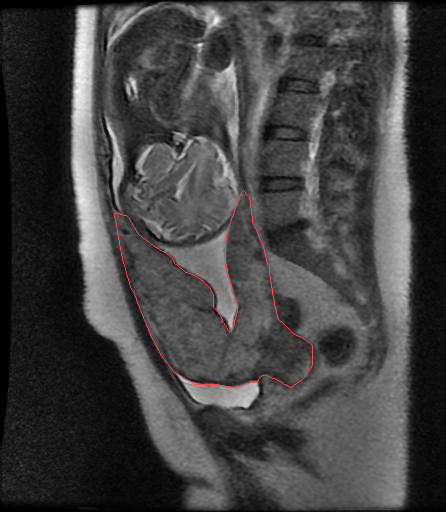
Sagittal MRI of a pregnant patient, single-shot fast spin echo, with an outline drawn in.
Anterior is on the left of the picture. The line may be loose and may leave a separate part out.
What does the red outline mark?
The placenta accreta region of interest. It takes up about 8% of the picture's area. It spans about 40% of the picture's height.